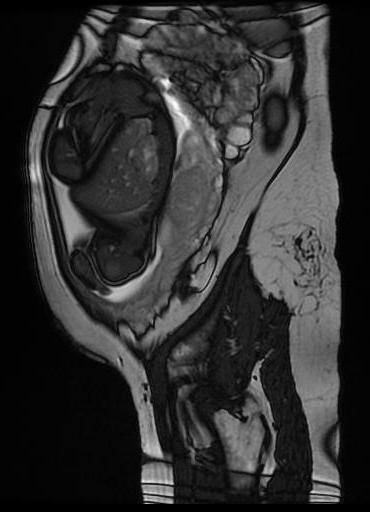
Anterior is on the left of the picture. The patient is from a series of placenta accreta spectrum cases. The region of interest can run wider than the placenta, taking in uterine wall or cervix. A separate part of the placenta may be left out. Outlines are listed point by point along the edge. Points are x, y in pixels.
MRI of the pelvis in pregnancy, sagittal plane, balanced SSFP.
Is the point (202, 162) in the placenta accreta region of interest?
Yes, it lies within the region.
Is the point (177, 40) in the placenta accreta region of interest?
No.
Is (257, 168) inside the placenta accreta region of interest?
No, it lies outside the region.
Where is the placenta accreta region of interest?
Placenta accreta region of interest: outline (202, 118) (218, 140) (218, 196) (199, 246) (177, 265) (160, 245) (159, 227) (187, 131).